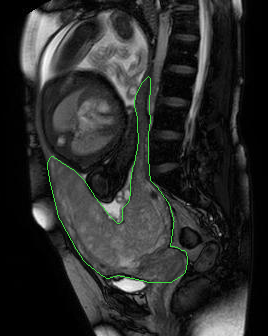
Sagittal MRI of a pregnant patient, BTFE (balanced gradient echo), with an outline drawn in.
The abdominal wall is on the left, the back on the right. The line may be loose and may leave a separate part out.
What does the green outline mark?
The placental region of interest. It takes up about 11% of the picture's area. From top to bottom the region covers roughly 60% of the picture.